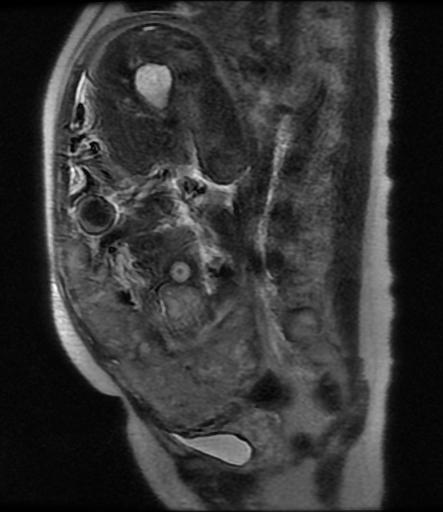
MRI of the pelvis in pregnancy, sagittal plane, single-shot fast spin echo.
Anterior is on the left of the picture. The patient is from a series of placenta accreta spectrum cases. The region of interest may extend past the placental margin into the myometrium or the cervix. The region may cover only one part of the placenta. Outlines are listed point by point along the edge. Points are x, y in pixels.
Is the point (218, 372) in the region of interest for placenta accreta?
Yes, it is inside.
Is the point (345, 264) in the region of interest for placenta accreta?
No, it is outside.
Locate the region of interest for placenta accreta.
Region of interest for placenta accreta: outline 67,229 88,249 92,269 105,275 171,353 182,354 206,338 249,301 258,367 250,393 222,429 193,436 163,429 91,353 63,302 55,270 59,237.